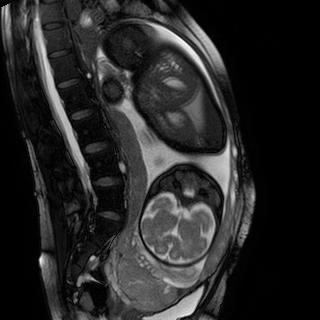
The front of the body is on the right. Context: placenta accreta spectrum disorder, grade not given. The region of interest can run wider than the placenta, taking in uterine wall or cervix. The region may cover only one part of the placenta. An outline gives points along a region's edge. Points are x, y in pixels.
Sagittal MRI of a pregnant patient, BTFE (balanced gradient echo).
The region of interest for placenta accreta takes up about 7% of the picture's area. From top to bottom the region covers roughly 65% of the picture.
Position of the region of interest for placenta accreta: outline (113, 111) (105, 111) (104, 115) (127, 168) (127, 198) (124, 229) (107, 254) (104, 267) (110, 290) (108, 316) (134, 319) (140, 314) (170, 305) (214, 273) (226, 252) (237, 218) (231, 199) (227, 198) (226, 220) (193, 286) (187, 290) (175, 291) (149, 277) (134, 256) (129, 234) (129, 225) (138, 215) (144, 197) (145, 169) (126, 119).